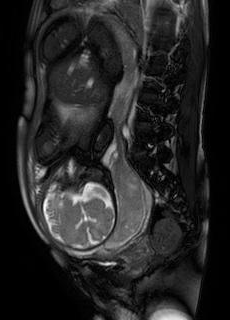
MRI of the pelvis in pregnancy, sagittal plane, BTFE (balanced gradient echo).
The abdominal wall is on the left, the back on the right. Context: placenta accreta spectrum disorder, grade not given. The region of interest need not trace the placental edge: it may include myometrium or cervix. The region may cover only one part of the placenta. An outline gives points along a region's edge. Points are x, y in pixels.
Placenta accreta region of interest: outline (107, 13) (121, 22) (139, 48) (138, 78) (129, 111) (119, 130) (121, 136) (126, 140) (124, 158) (138, 176) (150, 186) (151, 207) (149, 220) (142, 236) (129, 247) (114, 255) (96, 257) (95, 255) (107, 245) (113, 236) (119, 219) (119, 198) (115, 179) (115, 163) (119, 153) (119, 140) (112, 114) (122, 93) (126, 77) (124, 50).
- The region is at most about 15% as thick as it is long.